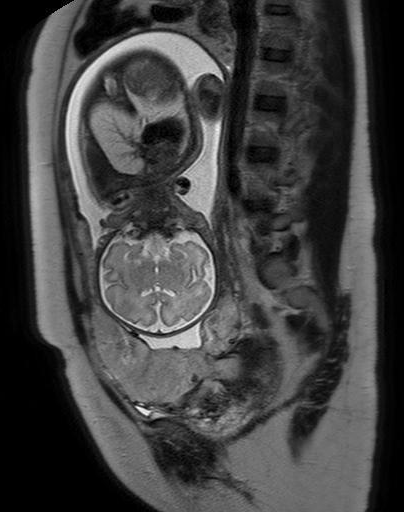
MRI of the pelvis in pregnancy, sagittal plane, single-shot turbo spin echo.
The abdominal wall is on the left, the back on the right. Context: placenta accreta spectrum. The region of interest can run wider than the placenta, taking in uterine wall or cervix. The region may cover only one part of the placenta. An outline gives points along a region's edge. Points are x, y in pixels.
Measurements: The region of interest for placenta accreta spans about 45% of the picture's height.
Region of interest for placenta accreta: outline 222,192 236,241 241,288 251,318 272,350 271,372 250,396 210,415 192,417 144,408 123,393 99,356 81,260 72,242 70,202 90,237 96,286 106,312 148,348 188,350 202,343 202,327 221,297 223,264 214,217.